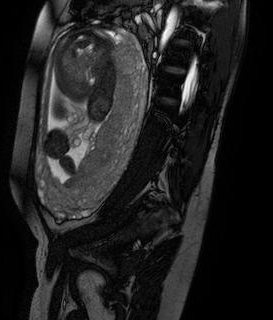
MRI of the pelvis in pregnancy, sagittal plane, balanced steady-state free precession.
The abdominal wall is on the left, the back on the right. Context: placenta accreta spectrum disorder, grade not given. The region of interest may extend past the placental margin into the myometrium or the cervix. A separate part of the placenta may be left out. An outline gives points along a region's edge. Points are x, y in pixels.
Position of the region of interest for placenta accreta: outline 122,30 134,35 147,69 146,108 140,135 124,171 98,208 84,216 58,218 48,211 36,193 43,164 47,165 51,178 59,185 64,184 66,178 76,174 86,155 97,147 101,126 112,113 117,100 116,42 118,33.
The region fills about 9% of the picture. It is at most about 20% as thick as it is long.